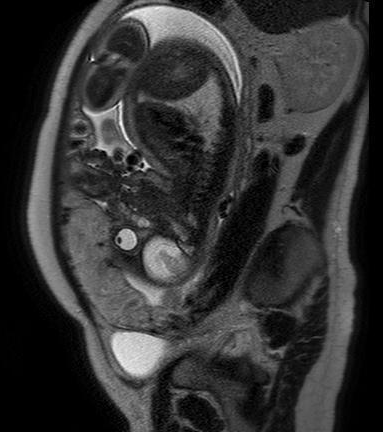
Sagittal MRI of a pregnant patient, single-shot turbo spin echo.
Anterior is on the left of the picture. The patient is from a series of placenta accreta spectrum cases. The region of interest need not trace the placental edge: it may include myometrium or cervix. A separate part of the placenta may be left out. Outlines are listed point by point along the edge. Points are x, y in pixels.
{"placental region of interest": "outline 62,185 92,202 106,224 108,264 146,304 165,308 169,290 179,293 178,311 166,333 111,325 87,294 66,260 58,219"}
The region takes up about 4% of the picture's area. At its thickest the region measures about 25% of its long extent.